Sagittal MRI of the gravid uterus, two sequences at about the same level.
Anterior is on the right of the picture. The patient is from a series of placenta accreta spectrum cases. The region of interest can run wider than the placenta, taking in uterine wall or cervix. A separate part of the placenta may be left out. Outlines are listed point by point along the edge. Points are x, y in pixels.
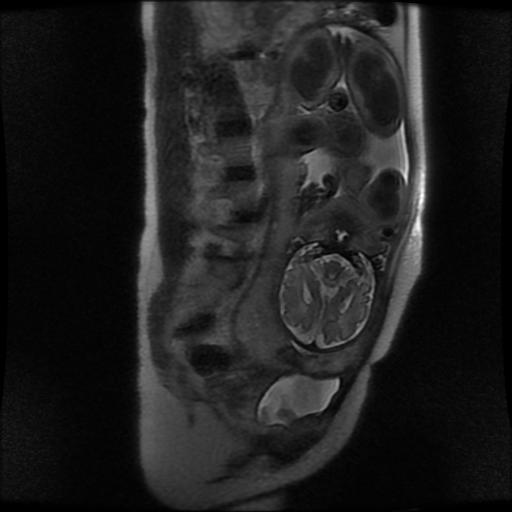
Image 1, single-shot fast spin echo: region of interest for placenta accreta, outline (281, 93) (266, 114) (268, 151) (275, 185) (270, 231) (258, 268) (234, 319) (246, 365) (218, 372) (210, 380) (215, 401) (224, 400) (231, 409) (240, 413) (244, 413) (278, 375) (287, 370) (315, 376) (329, 375) (347, 365) (360, 352) (365, 340) (339, 352) (302, 355) (279, 330) (271, 308) (274, 267) (294, 221) (293, 201) (302, 172) (300, 167) (281, 156) (278, 141) (290, 105).
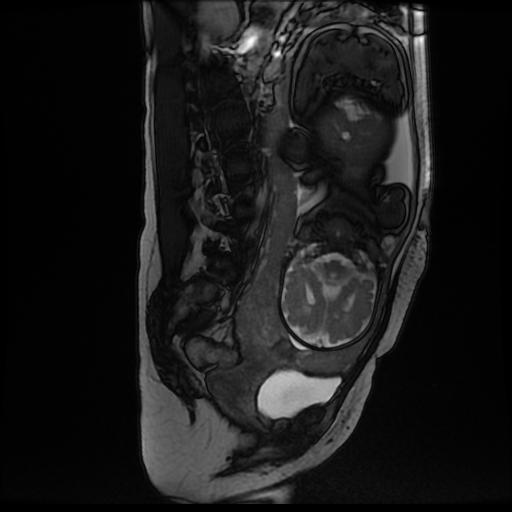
Image 2, balanced steady-state free precession: region of interest, outline (281, 108) (270, 111) (267, 121) (270, 190) (260, 249) (251, 280) (239, 294) (233, 314) (239, 360) (208, 377) (211, 397) (225, 419) (240, 419) (260, 383) (280, 367) (318, 376) (351, 367) (376, 326) (357, 343) (336, 353) (295, 352) (281, 327) (274, 287) (294, 216) (294, 182) (276, 154) (277, 136) (286, 121).